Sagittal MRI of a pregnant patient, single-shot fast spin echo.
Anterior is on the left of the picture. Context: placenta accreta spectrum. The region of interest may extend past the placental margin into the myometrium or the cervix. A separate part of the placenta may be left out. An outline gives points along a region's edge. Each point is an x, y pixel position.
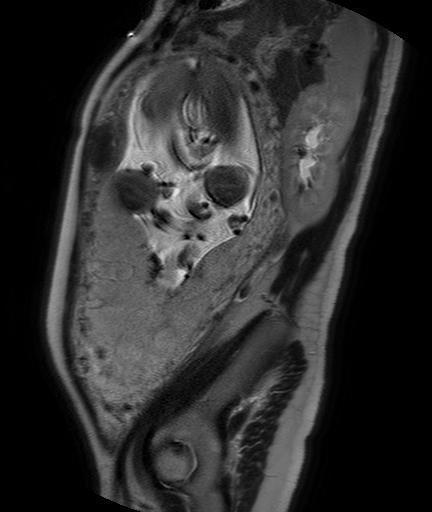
The placental region of interest fills about 9% of the picture.
Position of the placental region of interest: outline 98,173 105,173 138,226 154,279 168,294 212,249 242,231 216,318 187,362 127,410 107,406 90,388 72,336 83,224.